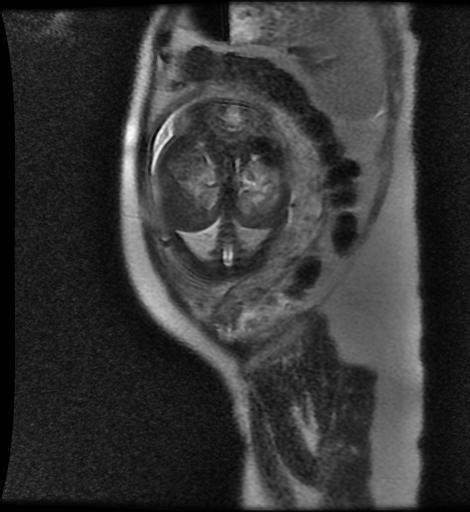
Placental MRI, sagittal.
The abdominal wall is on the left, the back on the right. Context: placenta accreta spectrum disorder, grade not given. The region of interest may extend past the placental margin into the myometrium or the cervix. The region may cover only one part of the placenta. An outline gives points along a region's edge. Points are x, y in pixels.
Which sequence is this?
Single-shot turbo spin echo.
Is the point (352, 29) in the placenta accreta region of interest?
No, it is outside.
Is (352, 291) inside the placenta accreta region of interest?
No.
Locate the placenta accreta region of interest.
Placenta accreta region of interest: outline 283,108 312,144 320,171 322,212 311,245 283,281 266,315 242,330 222,331 202,323 188,309 163,253 176,269 209,286 245,278 271,263 293,222 298,198 297,164 279,117.